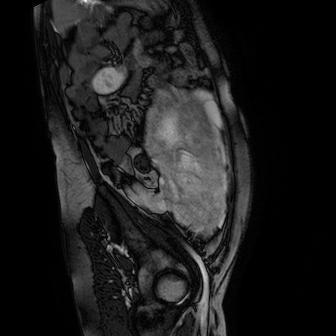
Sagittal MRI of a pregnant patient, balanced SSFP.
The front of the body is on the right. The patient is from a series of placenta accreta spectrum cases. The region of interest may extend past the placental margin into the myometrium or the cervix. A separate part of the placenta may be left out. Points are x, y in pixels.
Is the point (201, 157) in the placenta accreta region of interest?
Yes, it lies within the region.
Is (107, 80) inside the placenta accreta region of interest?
No, it lies outside the region.
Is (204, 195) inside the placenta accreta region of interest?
Yes, it is inside.